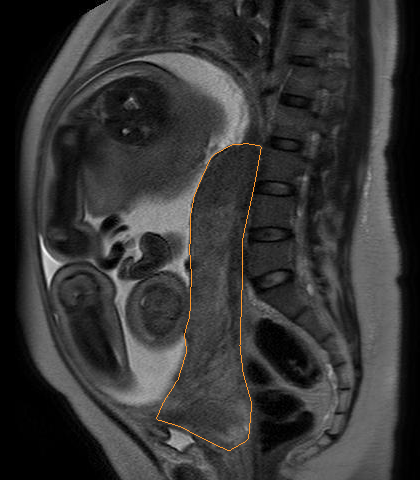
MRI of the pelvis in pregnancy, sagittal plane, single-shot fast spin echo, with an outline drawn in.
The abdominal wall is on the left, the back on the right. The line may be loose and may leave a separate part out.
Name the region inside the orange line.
The placental region of interest. At its thickest the region measures about 25% of its long extent.